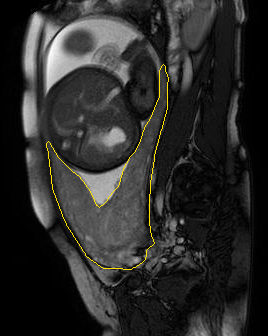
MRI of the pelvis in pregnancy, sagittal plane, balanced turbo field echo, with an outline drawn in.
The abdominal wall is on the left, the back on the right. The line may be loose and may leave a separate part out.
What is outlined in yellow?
The region of interest for placenta accreta. It fills about 9% of the picture.